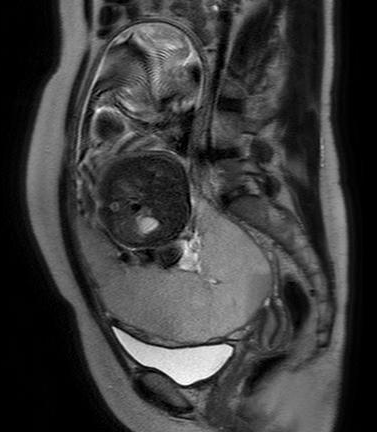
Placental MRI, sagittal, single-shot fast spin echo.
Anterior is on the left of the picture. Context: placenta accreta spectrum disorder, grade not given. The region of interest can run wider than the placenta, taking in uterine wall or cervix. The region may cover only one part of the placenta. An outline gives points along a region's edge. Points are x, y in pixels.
Region of interest for placenta accreta: outline 206,200 265,235 276,250 279,292 288,310 279,348 251,348 244,339 153,345 110,324 99,303 76,242 74,208 123,268 202,272 197,209.
Measurements: The region fills about 11% of the picture. From top to bottom the region covers roughly 35% of the picture.